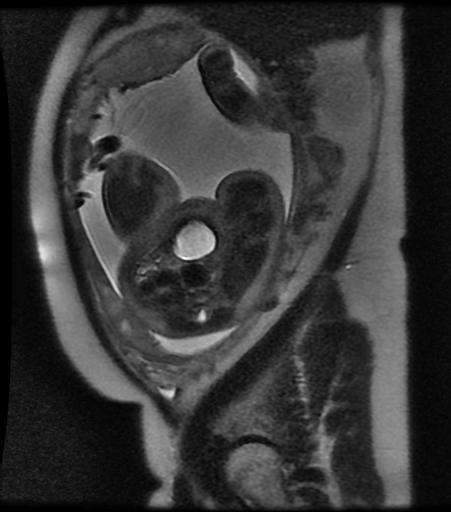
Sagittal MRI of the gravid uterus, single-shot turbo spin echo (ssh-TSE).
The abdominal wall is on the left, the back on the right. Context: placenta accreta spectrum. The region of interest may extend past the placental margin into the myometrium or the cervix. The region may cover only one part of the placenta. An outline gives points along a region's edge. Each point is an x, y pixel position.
- From top to bottom the placenta accreta region of interest covers roughly 65% of the picture.
- It takes up about 5% of the picture's area.
Placenta accreta region of interest: outline 173,28 204,28 213,38 159,76 116,82 89,104 69,195 114,295 153,341 188,363 182,366 152,365 123,350 97,316 71,243 58,172 71,96 84,70 133,37.